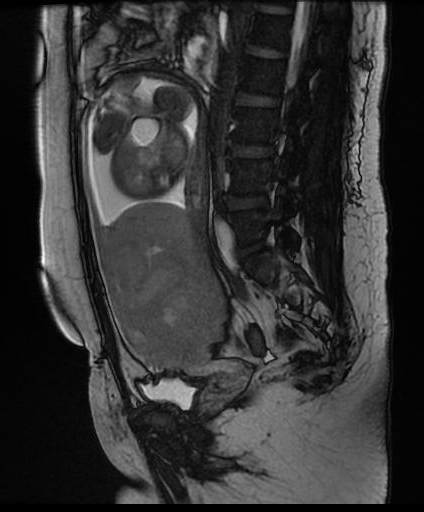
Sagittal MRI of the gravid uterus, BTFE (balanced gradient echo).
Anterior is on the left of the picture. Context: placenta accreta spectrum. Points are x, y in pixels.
Maternal bowel: (166, 62).
Maternal vertebral body: (259, 76).
Amniotic fluid: (108, 202).
Placenta: (158, 222).
Subcutaneous fat: (347, 405), (129, 458) and (298, 464).